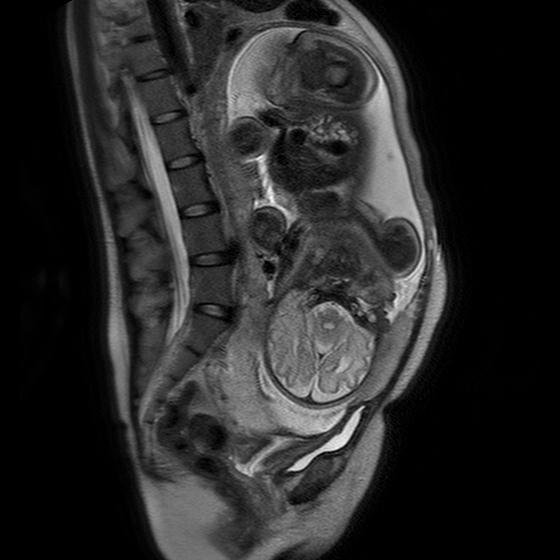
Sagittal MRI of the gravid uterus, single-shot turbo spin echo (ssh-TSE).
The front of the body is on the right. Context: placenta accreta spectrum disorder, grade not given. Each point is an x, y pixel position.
Fetal trunk: (349, 157).
Fetal limb: (394, 246).
Myometrium: (385, 346).
Rectum or sigmoid colon: (179, 432).